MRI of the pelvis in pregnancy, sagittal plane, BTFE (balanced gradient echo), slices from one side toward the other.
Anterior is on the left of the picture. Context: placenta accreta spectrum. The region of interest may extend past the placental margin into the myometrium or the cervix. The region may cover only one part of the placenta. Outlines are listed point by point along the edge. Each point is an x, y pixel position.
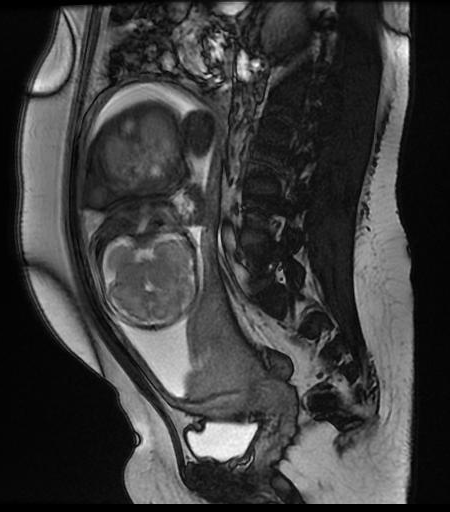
Image 1: region of interest for placenta accreta, outline 207,234 216,246 219,280 233,321 262,371 253,399 239,412 222,418 184,410 190,398 193,364 190,331 207,287 201,252.
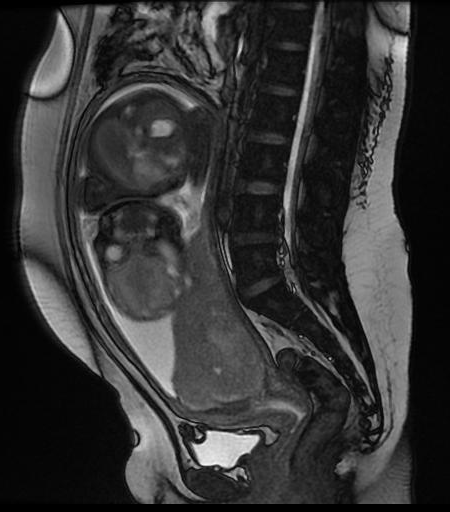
Image 2: region of interest, outline 215,227 238,305 284,377 302,384 311,398 311,415 290,435 263,425 199,424 177,413 176,315 193,285 191,240.
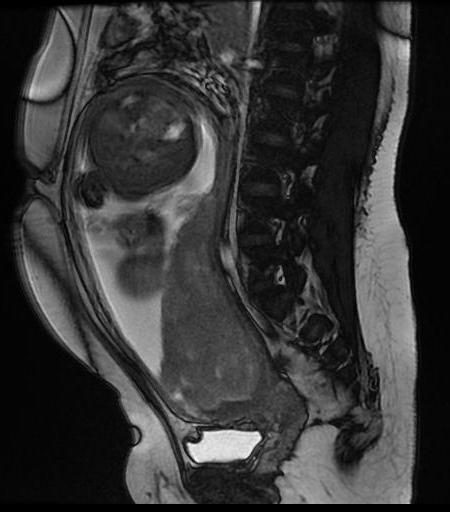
Image 3: region of interest, outline 216,193 225,199 222,269 270,360 257,404 224,424 182,420 161,399 160,387 166,351 162,300 173,279 178,233.
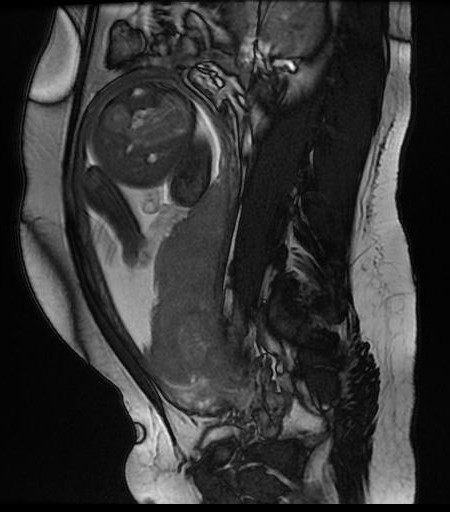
Image 4: region of interest, outline 233,166 240,174 220,304 254,394 242,409 203,414 167,399 141,363 156,337 159,248.
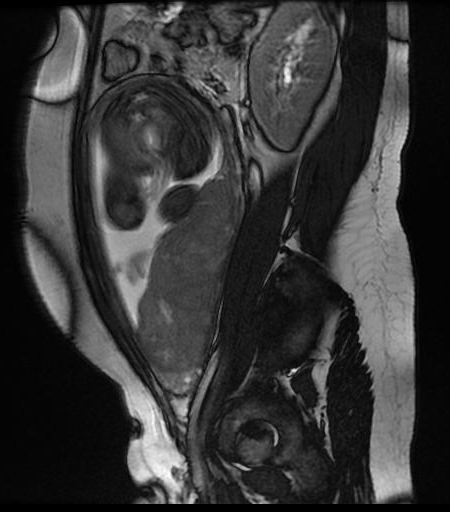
Image 5: region of interest, outline 227,168 240,170 245,211 200,378 191,392 178,396 153,375 138,346 140,302 162,239.
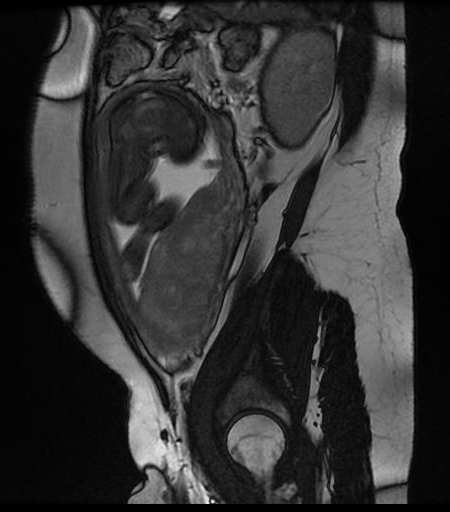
Image 6: region of interest, outline 237,163 245,191 218,310 199,353 171,373 133,324 144,273 154,244 191,198.
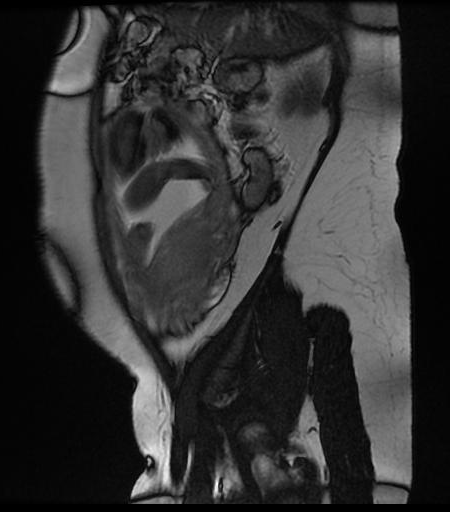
Image 7: region of interest, outline 230,187 238,245 204,294 196,320 182,331 159,330 144,318 142,286 162,245 169,231.